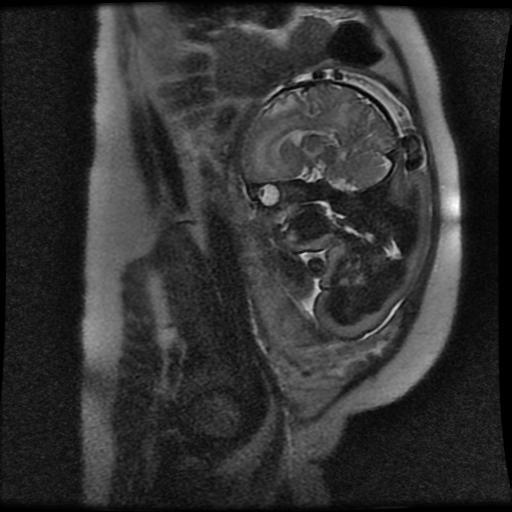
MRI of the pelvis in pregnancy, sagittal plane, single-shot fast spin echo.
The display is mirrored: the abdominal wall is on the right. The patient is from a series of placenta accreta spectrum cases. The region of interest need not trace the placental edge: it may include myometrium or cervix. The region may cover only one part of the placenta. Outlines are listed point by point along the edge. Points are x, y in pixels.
Measurements: The region of interest for placenta accreta takes up about 4% of the picture's area. It spans about 45% of the picture's height.
Region of interest for placenta accreta: outline (235, 175) (229, 177) (232, 224) (263, 354) (286, 391) (315, 395) (339, 389) (370, 369) (390, 342) (404, 305) (393, 322) (368, 342) (340, 346) (321, 333) (303, 306) (282, 288).